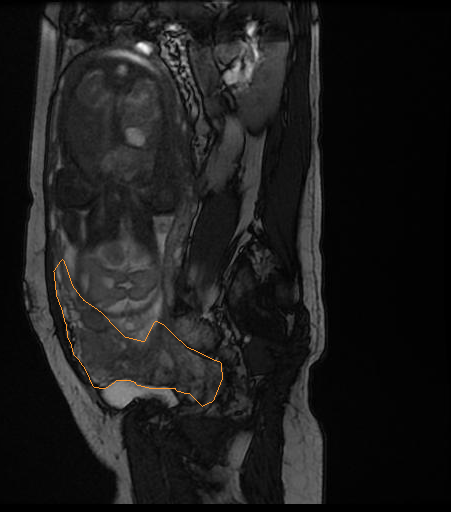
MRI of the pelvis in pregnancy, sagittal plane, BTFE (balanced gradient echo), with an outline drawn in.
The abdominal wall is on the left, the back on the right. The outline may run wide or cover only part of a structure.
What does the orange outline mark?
The placental region of interest. It takes up about 4% of the picture's area. It is at most about 25% as thick as it is long.